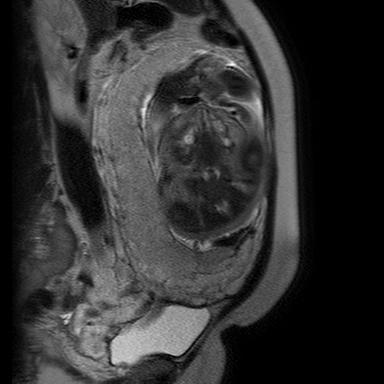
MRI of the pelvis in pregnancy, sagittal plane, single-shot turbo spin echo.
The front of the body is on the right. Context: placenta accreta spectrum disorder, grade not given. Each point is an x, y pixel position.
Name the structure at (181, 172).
Fetal trunk.
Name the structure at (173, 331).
Maternal bladder.
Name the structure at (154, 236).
Placenta.
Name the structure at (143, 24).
Maternal bowel.
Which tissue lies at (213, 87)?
Fetal limb.